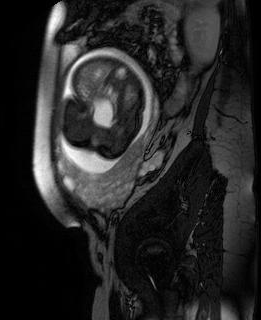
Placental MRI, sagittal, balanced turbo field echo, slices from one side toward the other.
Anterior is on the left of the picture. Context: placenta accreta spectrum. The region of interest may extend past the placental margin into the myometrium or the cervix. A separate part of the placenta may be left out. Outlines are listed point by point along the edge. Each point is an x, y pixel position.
Image 1: region of interest for placenta accreta, outline (154, 129) (151, 141) (140, 163) (132, 190) (123, 207) (117, 208) (113, 213) (107, 215) (75, 202) (60, 178) (55, 161) (56, 149) (73, 167) (84, 174) (91, 176) (103, 174) (132, 145).
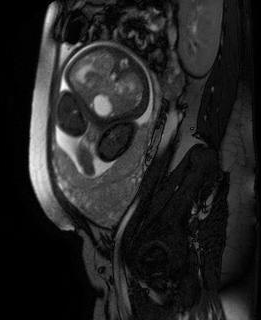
Image 2: region of interest, outline (153, 121) (143, 175) (131, 204) (113, 228) (92, 223) (62, 194) (53, 170) (55, 144) (69, 156) (79, 174) (95, 181) (127, 151) (142, 126).
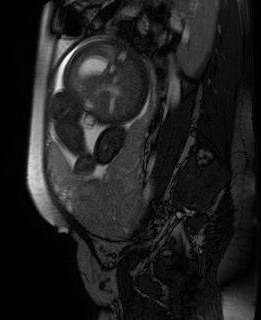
Image 3: region of interest, outline (151, 117) (143, 153) (143, 205) (138, 222) (127, 240) (96, 237) (72, 217) (53, 195) (47, 176) (50, 145) (56, 147) (77, 175) (104, 180) (108, 166) (126, 143) (131, 127) (138, 120).
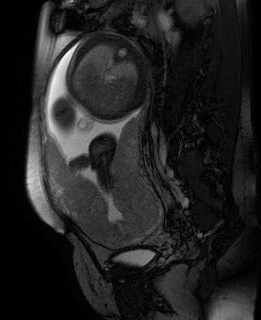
Image 4: region of interest, outline (140, 115) (144, 115) (141, 130) (142, 154) (147, 175) (159, 195) (164, 211) (165, 231) (141, 244) (106, 247) (78, 228) (51, 196) (45, 169) (45, 145) (47, 138) (51, 140) (63, 164) (82, 174) (94, 185) (106, 207) (107, 220) (114, 227) (123, 222) (125, 216) (112, 201) (115, 183) (112, 164) (123, 127) (131, 118).
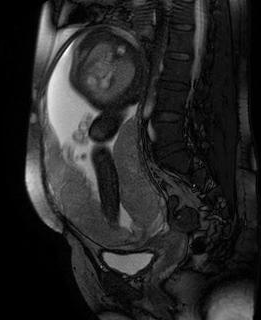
Image 5: region of interest, outline (138, 116) (145, 165) (164, 198) (167, 220) (171, 228) (187, 235) (184, 259) (179, 263) (157, 251) (107, 248) (90, 239) (65, 217) (45, 183) (45, 123) (55, 134) (62, 161) (80, 174) (104, 220) (131, 234) (134, 221) (120, 203) (114, 146) (123, 125).
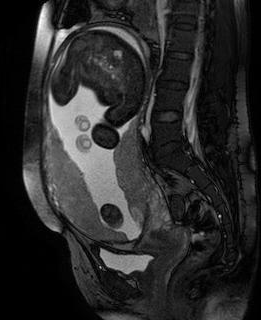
Image 6: region of interest, outline (137, 117) (140, 119) (142, 154) (150, 175) (165, 198) (172, 225) (184, 227) (189, 232) (186, 253) (173, 255) (135, 252) (93, 240) (79, 231) (56, 208) (48, 188) (44, 157) (45, 123) (51, 124) (54, 133) (60, 138) (62, 151) (81, 175) (96, 210) (98, 222) (130, 241) (136, 240) (143, 226) (132, 214) (113, 156) (125, 130).
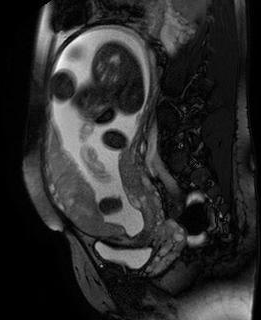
Image 7: region of interest, outline (50, 120) (60, 151) (69, 163) (76, 166) (80, 180) (90, 186) (92, 199) (102, 221) (119, 225) (127, 235) (135, 235) (142, 230) (144, 216) (126, 194) (119, 169) (119, 155) (144, 132) (147, 142) (145, 164) (157, 192) (162, 215) (183, 229) (183, 246) (168, 252) (149, 245) (136, 248) (121, 246) (106, 242) (73, 224) (55, 203) (47, 183) (43, 152).
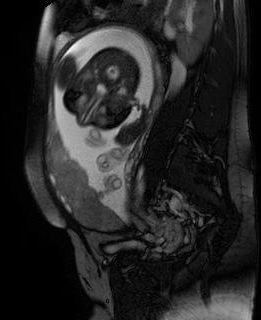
Image 8: region of interest, outline (55, 133) (98, 201) (115, 213) (125, 229) (91, 229) (64, 206) (52, 183) (45, 155) (46, 139).
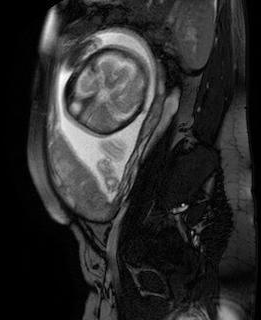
Image 9: region of interest, outline (54, 134) (62, 135) (104, 199) (118, 206) (114, 215) (99, 221) (78, 213) (57, 191) (47, 157) (47, 141).
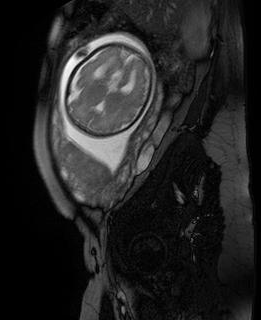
Image 10: region of interest, outline (58, 138) (66, 138) (93, 161) (107, 165) (116, 194) (108, 207) (84, 203) (68, 187) (53, 160) (52, 143).